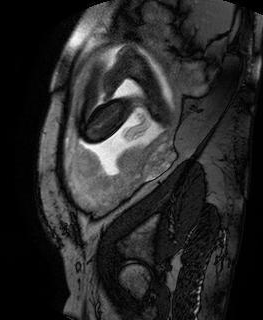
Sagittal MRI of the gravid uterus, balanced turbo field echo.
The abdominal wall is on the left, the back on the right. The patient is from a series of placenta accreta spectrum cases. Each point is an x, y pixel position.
Position of the subcutaneous fat: (88, 37).
Position of the iliopsoas muscle: (197, 125).
Position of the umbilical cord: (139, 128).
Position of the amniotic fluid: (107, 150).
Position of the placenta: (139, 168) and (108, 192).
Position of the hip bone: (160, 236).
Position of the hip or thigh muscle: (122, 299).